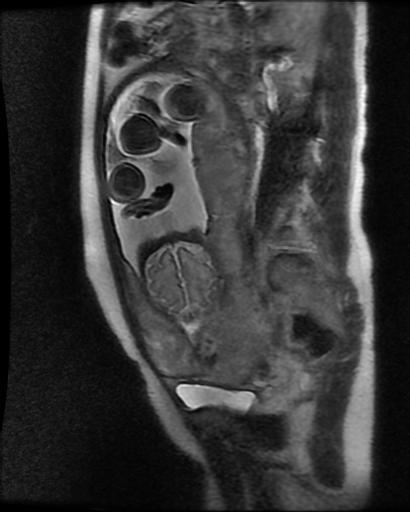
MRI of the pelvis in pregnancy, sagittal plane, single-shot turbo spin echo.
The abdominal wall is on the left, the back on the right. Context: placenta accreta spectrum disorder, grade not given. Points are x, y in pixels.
Position of the maternal kidney: (293, 74).
Position of the paraspinal muscle: (339, 115).
Position of the iliopsoas muscle: (282, 172).
Position of the amniotic fluid: (184, 211).
Position of the placenta: (243, 326).
Position of the gluteal muscle: (343, 353).